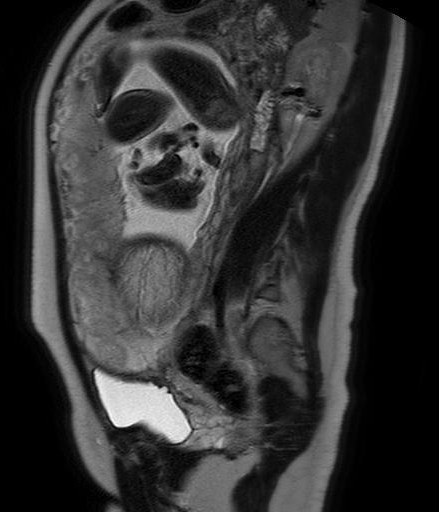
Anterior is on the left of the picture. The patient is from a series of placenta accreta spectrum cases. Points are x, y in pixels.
Sagittal MRI of a pregnant patient, single-shot fast spin echo.
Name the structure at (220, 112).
Fetal limb.
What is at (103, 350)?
Placenta.
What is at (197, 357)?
Rectum or sigmoid colon.
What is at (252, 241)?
Iliopsoas muscle.
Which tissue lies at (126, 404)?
Maternal bladder.